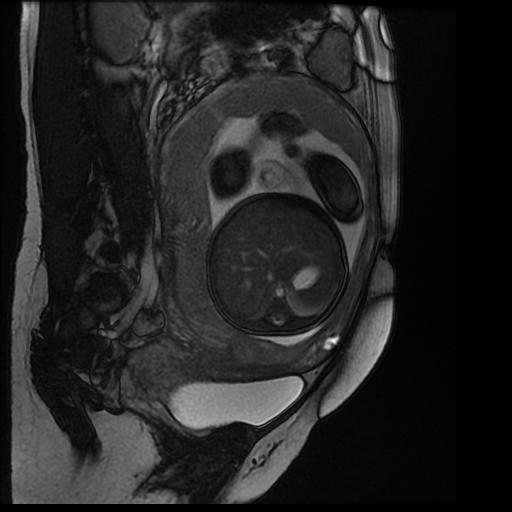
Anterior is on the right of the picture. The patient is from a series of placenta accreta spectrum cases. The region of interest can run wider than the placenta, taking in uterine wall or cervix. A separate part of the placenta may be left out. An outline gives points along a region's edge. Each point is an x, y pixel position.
Sagittal MRI of the gravid uterus, BTFE (balanced gradient echo).
Position of the placenta accreta region of interest: outline 287,71 242,74 214,87 184,110 162,141 156,203 163,232 163,296 170,320 162,336 128,360 152,391 169,391 192,380 235,381 302,373 328,353 341,329 339,314 307,339 265,343 247,338 217,318 206,289 204,256 211,229 205,177 198,159 225,119 289,109 341,146 359,165 373,166 376,159 366,123 328,83.
Measurements: From top to bottom the region covers roughly 65% of the picture.